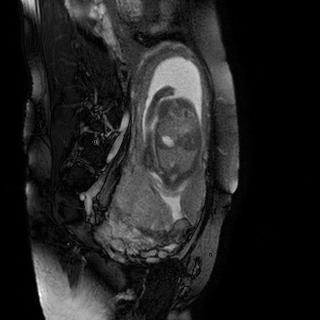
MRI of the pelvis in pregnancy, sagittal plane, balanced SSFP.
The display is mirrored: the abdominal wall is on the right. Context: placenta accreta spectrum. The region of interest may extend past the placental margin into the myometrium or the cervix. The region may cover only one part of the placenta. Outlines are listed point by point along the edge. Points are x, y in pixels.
Placental region of interest: outline 133,128 120,179 96,235 113,250 136,254 187,240 201,216 206,187 203,169 183,190 180,204 186,217 173,225 171,210 139,170 140,142.
- From top to bottom the region covers roughly 40% of the picture.